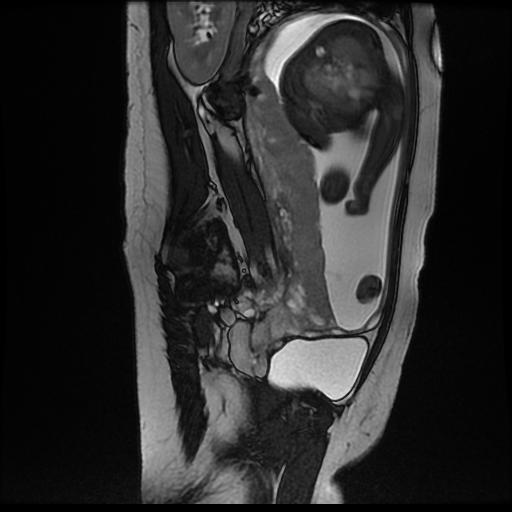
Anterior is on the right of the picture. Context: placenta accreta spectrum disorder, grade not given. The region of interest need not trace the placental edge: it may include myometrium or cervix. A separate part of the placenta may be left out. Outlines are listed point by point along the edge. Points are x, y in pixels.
Sagittal MRI of a pregnant patient, balanced turbo field echo.
Region of interest for placenta accreta: outline 262,77 251,79 260,94 248,95 244,123 262,179 278,255 281,304 290,323 304,335 339,336 343,331 331,312 321,274 324,255 311,154 291,129 275,88.
The region takes up about 5% of the picture's area.